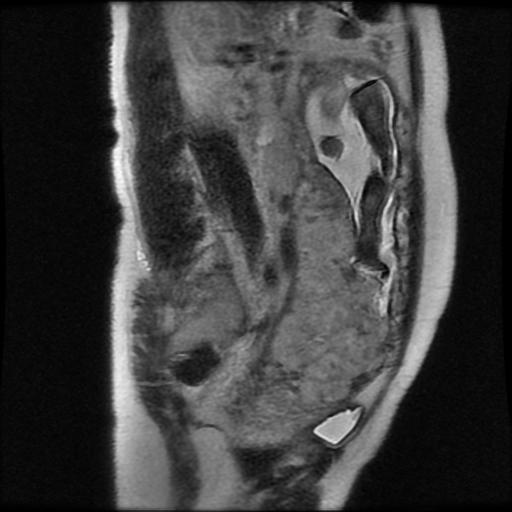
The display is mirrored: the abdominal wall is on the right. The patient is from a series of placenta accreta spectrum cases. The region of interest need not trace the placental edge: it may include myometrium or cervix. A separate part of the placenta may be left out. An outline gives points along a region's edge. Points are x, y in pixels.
MRI of the pelvis in pregnancy, sagittal plane, single-shot turbo spin echo (ssh-TSE).
{"placenta accreta region of interest": "outline 313,161 302,162 293,195 297,256 291,286 229,401 228,422 242,440 264,442 309,425 375,377 387,355 386,318 372,310 367,283 348,264 353,215 342,189"}
The region fills about 9% of the picture. It spans about 55% of the picture's height.